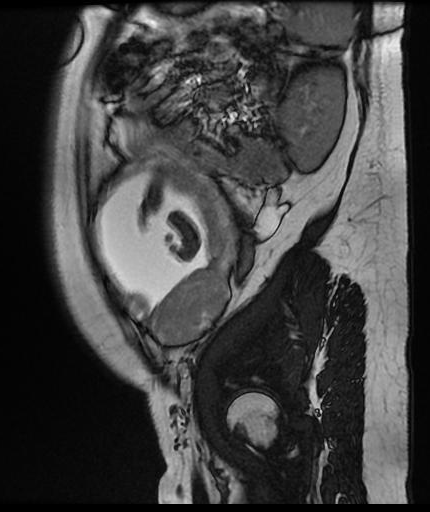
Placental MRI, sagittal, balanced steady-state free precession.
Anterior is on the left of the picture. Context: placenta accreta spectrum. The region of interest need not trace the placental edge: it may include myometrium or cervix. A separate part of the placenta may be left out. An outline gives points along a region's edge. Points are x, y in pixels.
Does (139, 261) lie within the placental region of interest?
No, it is outside.
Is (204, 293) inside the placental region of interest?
Yes, it lies within the region.
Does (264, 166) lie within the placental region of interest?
No, it is outside.
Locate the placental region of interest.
Placental region of interest: outline 179,166 199,175 217,192 231,223 236,252 228,268 227,304 211,328 192,343 171,347 155,340 139,322 193,270 207,263 196,202 192,194 179,191 173,178.